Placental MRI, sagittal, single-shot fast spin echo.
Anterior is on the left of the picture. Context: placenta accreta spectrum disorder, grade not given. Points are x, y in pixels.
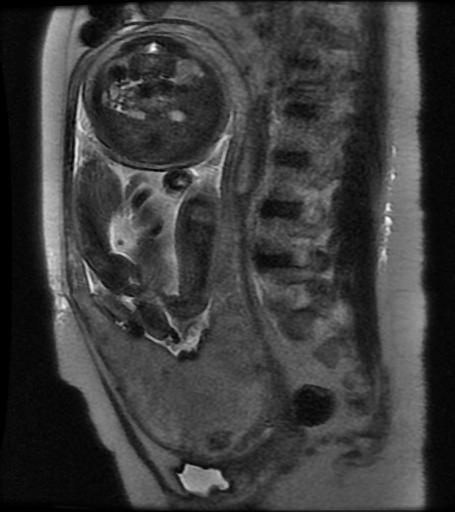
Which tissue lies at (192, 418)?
Placenta.
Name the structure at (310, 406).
Rectum or sigmoid colon.
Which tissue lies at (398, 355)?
Subcutaneous fat.
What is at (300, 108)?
Maternal vertebral body.